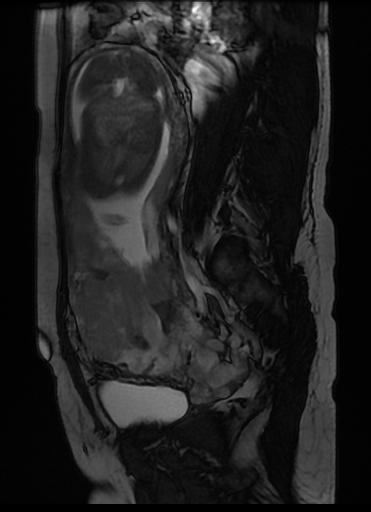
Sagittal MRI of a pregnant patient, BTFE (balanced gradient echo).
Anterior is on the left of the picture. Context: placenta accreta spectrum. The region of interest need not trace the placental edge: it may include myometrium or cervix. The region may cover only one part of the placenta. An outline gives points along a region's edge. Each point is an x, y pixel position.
Position of the region of interest for placenta accreta: outline (59, 181) (83, 198) (97, 225) (143, 275) (158, 259) (161, 232) (152, 191) (160, 183) (178, 238) (184, 304) (198, 322) (211, 329) (228, 326) (256, 346) (248, 372) (228, 393) (205, 398) (111, 379) (78, 354).
- The region fills about 11% of the picture.
- From top to bottom the region covers roughly 40% of the picture.